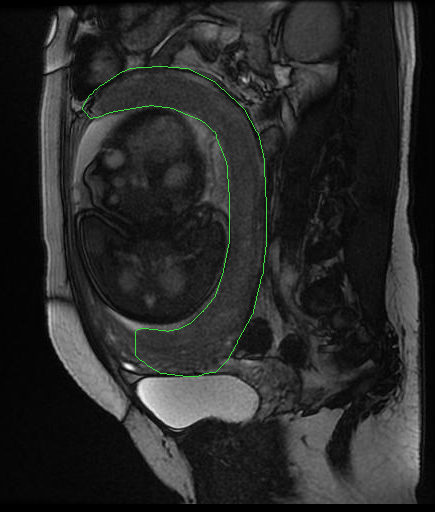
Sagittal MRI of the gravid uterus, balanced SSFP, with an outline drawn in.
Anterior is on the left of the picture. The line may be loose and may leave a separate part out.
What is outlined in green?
The placenta accreta region of interest. At its thickest the region measures about 15% of its long extent. From top to bottom the region covers roughly 60% of the picture.